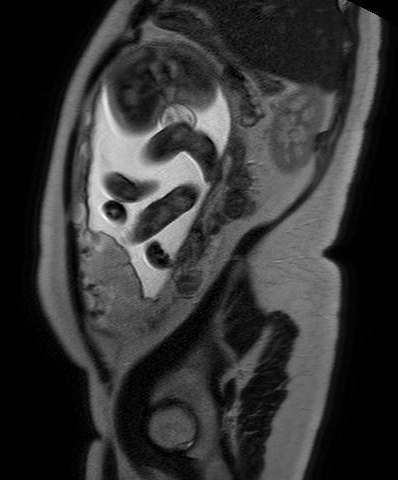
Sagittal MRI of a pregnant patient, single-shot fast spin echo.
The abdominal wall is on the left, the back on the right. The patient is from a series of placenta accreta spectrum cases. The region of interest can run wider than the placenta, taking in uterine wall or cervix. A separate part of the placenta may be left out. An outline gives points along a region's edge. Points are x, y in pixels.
Position of the placenta accreta region of interest: outline (76, 229) (114, 239) (144, 297) (156, 300) (171, 283) (171, 316) (149, 335) (130, 340) (92, 328) (80, 292) (73, 245).
- The region spans about 25% of the picture's height.